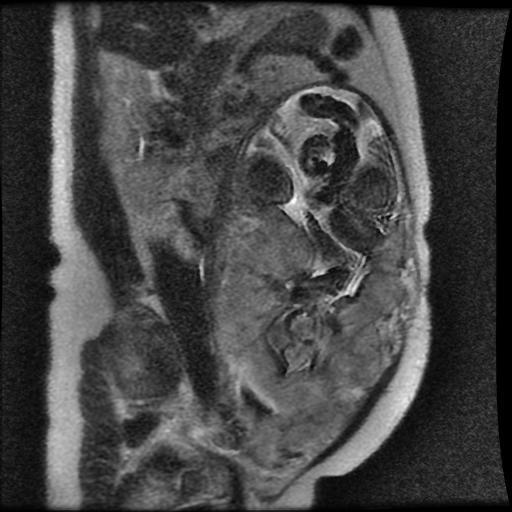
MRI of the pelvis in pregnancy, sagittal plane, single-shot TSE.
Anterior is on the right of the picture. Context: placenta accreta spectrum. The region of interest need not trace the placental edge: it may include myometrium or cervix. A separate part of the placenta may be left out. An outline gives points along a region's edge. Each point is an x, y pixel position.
- From top to bottom the placenta accreta region of interest covers roughly 60% of the picture.
- It fills about 11% of the picture.
Placenta accreta region of interest: outline 238,164 215,247 215,325 253,438 261,453 281,460 303,454 338,427 396,353 412,299 414,245 406,211 379,247 367,278 334,313 316,358 287,373 269,345 270,331 286,302 286,283 307,269 305,252 294,231 258,205.